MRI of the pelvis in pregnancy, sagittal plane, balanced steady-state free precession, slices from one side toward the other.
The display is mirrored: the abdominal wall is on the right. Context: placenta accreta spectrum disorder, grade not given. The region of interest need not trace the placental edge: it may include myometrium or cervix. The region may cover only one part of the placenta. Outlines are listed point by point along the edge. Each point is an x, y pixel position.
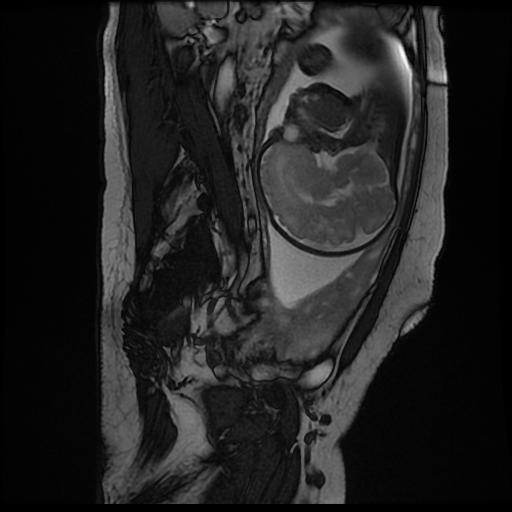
Image 1: placental region of interest, outline 397,227 343,273 292,309 285,309 272,292 269,298 269,337 275,355 294,360 310,359 319,356 336,340 373,283.
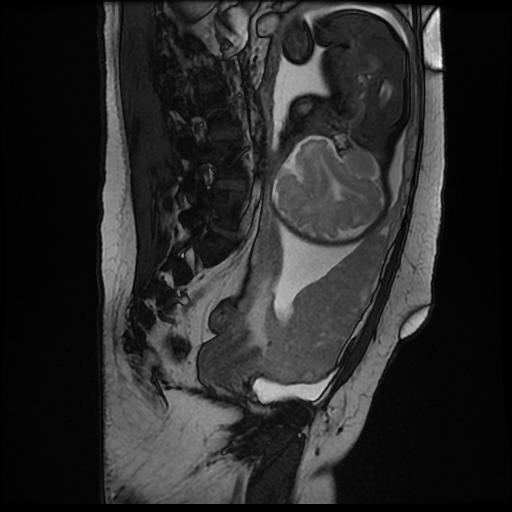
Image 2: region of interest, outline 266,208 261,210 243,295 224,331 206,343 201,354 201,373 225,385 243,384 257,376 284,384 311,383 331,372 370,304 385,253 385,242 376,230 306,288 297,298 290,322 280,326 270,300 279,269 278,232.
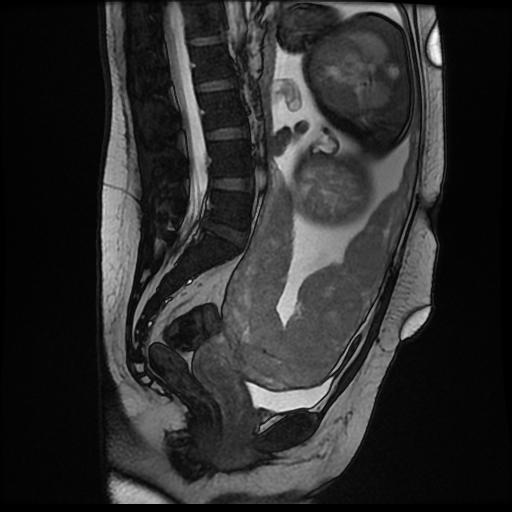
Image 3: region of interest, outline 269,168 252,237 226,291 225,335 200,349 192,366 201,379 242,376 269,389 317,386 384,283 410,207 413,171 382,202 343,263 306,280 297,315 284,327 274,310 293,246 292,205.
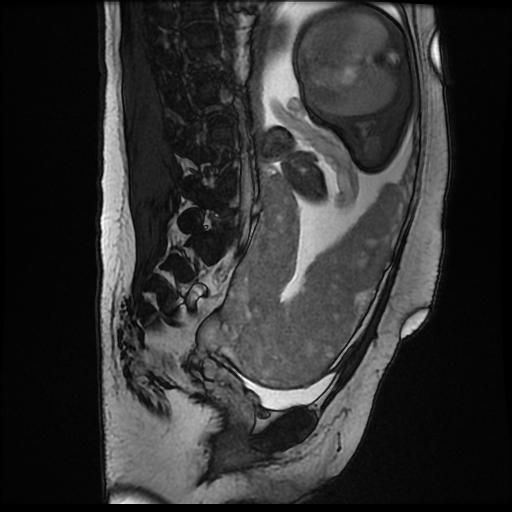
Image 4: region of interest, outline 274,175 260,177 260,225 230,279 215,328 221,350 238,370 270,387 294,388 318,378 344,349 386,271 405,206 400,189 385,184 365,215 314,261 302,289 281,302 281,288 297,267 298,210.
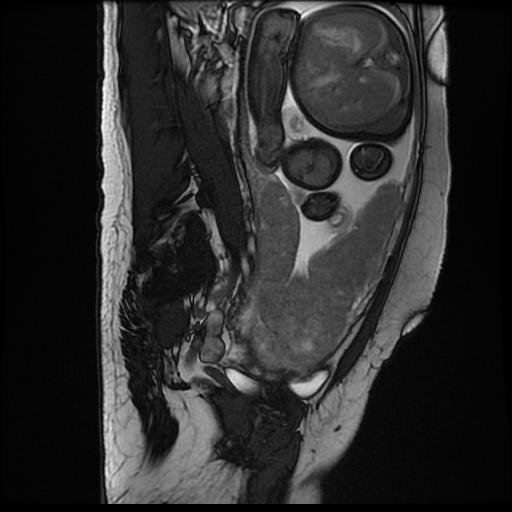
Image 5: region of interest, outline 268,178 249,183 257,260 241,329 265,367 305,371 331,355 364,312 399,227 401,195 394,185 382,184 358,213 357,228 312,260 304,281 286,284 296,257 297,208 282,182.
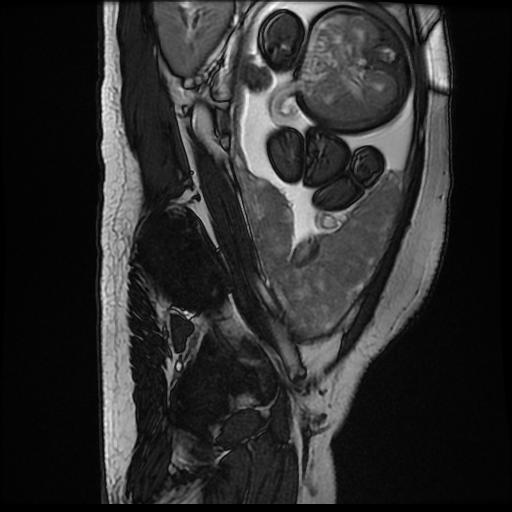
Image 6: region of interest, outline 238,165 233,167 260,265 289,328 299,339 330,329 365,285 397,222 401,209 397,178 388,172 386,180 334,232 303,242 288,259 295,221 290,204 262,177.
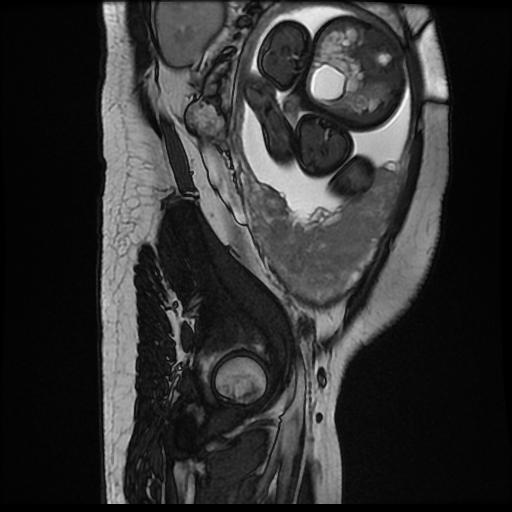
Image 7: region of interest, outline 242,158 241,183 248,217 278,275 293,292 316,303 330,304 349,292 371,263 395,203 398,179 380,166 374,183 362,196 347,200 327,222 308,226 291,219 283,198 271,185 257,180.
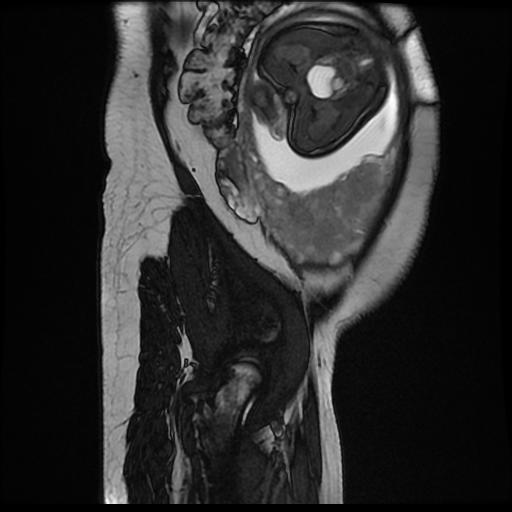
Image 8: region of interest, outline 244,116 246,168 259,216 271,235 297,259 333,261 355,249 380,211 395,174 396,144 335,184 290,194 263,172.
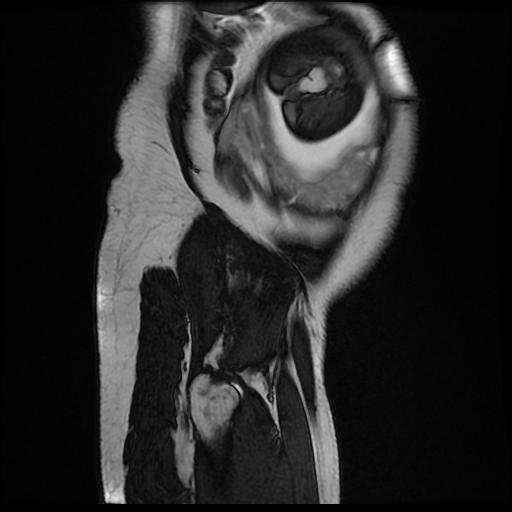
Image 9: region of interest, outline 264,120 269,163 277,184 288,196 298,202 328,207 345,204 354,196 376,154 379,135 367,144 353,149 321,180 306,181 294,177 279,162.